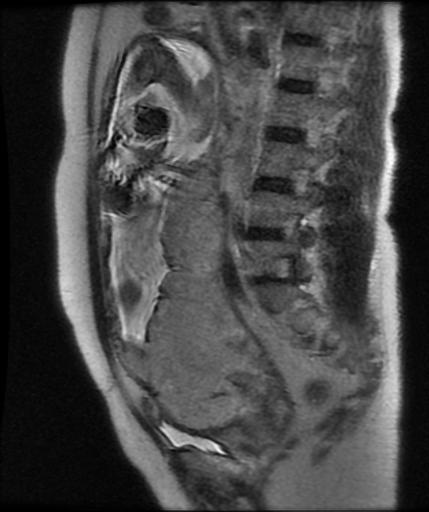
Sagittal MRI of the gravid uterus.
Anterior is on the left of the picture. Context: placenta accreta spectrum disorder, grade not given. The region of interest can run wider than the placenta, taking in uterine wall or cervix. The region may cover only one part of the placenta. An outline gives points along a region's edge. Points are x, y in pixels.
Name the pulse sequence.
Single-shot turbo spin echo.
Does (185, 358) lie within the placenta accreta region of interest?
Yes, it lies within the region.
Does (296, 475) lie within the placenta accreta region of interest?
No, it lies outside the region.
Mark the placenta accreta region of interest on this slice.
Placenta accreta region of interest: outline (210, 162) (220, 213) (221, 282) (290, 405) (283, 427) (259, 451) (237, 453) (167, 423) (121, 355) (122, 340) (146, 343) (161, 285) (175, 271) (164, 241) (170, 194).